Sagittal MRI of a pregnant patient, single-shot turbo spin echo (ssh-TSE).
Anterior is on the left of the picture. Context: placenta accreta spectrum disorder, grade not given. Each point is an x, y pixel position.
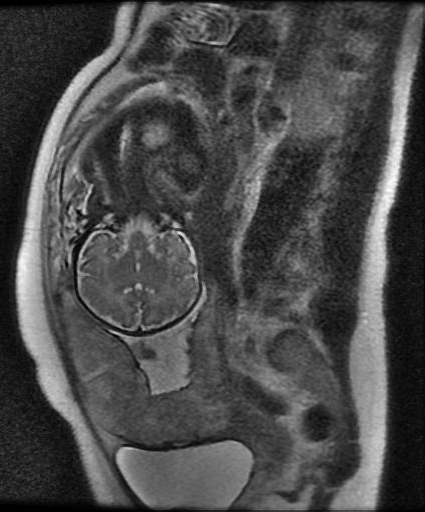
Fetal limb: (105, 148).
Paraspinal muscle: (360, 162).
Fetal brain: (180, 244).
Subcutaneous fat: (364, 367).
Amniotic fluid: (168, 374).
Placenta: (134, 413).
Myometrium: (187, 435).
Maternal bladder: (223, 473).